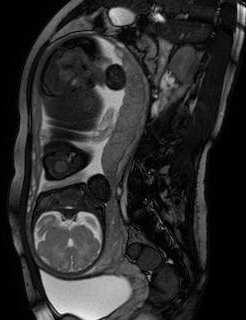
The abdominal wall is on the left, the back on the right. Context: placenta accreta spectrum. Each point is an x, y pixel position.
MRI of the pelvis in pregnancy, sagittal plane, balanced turbo field echo.
Position of the subcutaneous fat: (76, 26).
Position of the maternal bowel: (130, 34).
Position of the myometrium: (113, 209).
Position of the fetal brain: (54, 217).
Position of the maternal bladder: (106, 293) and (67, 296).